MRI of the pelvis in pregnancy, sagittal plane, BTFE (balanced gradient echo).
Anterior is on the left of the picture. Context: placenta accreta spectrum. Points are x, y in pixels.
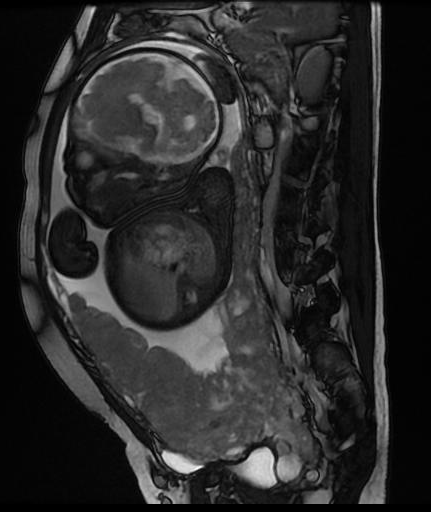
Maternal bowel: (262, 36).
Fetal brain: (173, 142).
Placenta: (249, 212) and (176, 412).
Fetal trunk: (198, 261).
Amniotic fluid: (197, 343).